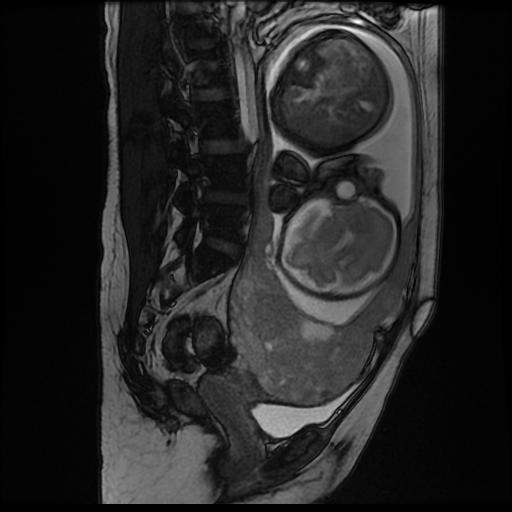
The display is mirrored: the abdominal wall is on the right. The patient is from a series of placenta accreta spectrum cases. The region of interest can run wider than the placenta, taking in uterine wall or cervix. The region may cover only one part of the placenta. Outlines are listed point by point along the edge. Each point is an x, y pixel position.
Sagittal MRI of a pregnant patient, two sequences at about the same level.
Image 1, BTFE (balanced gradient echo): placental region of interest, outline (260, 196) (247, 249) (229, 289) (232, 360) (204, 373) (199, 383) (206, 404) (235, 420) (241, 420) (258, 401) (321, 404) (362, 379) (371, 360) (375, 333) (400, 311) (413, 269) (415, 215) (406, 225) (389, 279) (362, 312) (345, 323) (312, 324) (280, 287) (272, 260) (272, 221).
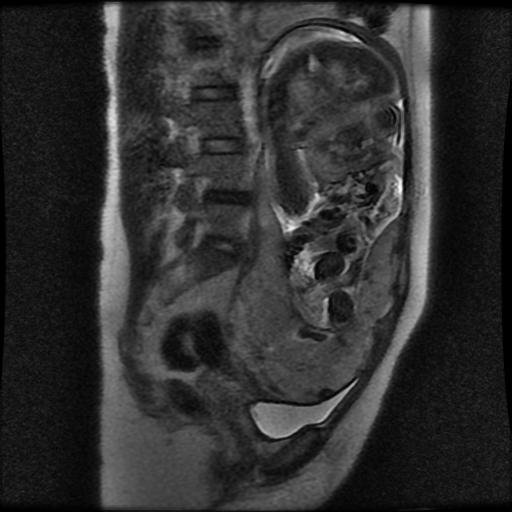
Image 2, single-shot turbo spin echo (ssh-TSE): region of interest, outline (261, 153) (251, 232) (226, 329) (230, 360) (197, 382) (201, 399) (222, 413) (262, 401) (329, 399) (365, 364) (397, 291) (401, 215) (373, 245) (370, 276) (347, 321) (330, 330) (305, 324) (291, 301) (289, 261) (265, 195).